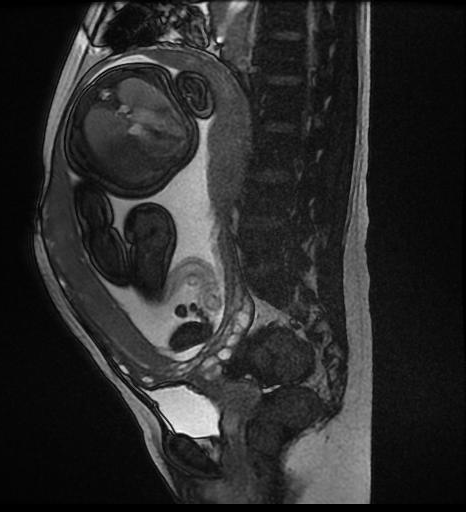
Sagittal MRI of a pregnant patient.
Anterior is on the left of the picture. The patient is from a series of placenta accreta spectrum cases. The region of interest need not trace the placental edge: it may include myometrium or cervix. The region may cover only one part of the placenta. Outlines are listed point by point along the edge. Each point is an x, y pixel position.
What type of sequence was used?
Balanced steady-state free precession.
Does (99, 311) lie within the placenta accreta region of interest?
Yes, it is inside.
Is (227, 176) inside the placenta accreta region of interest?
Yes, it is inside.
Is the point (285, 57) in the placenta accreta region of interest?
No, it lies outside the region.
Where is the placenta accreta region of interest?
Placenta accreta region of interest: outline 148,45 187,46 214,56 237,80 249,108 246,181 229,225 253,303 223,373 228,382 253,386 258,402 236,412 186,382 143,386 116,365 66,296 43,237 42,205 58,140 79,244 119,309 177,362 205,347 219,328 225,308 222,230 207,183 213,87 198,71 146,54.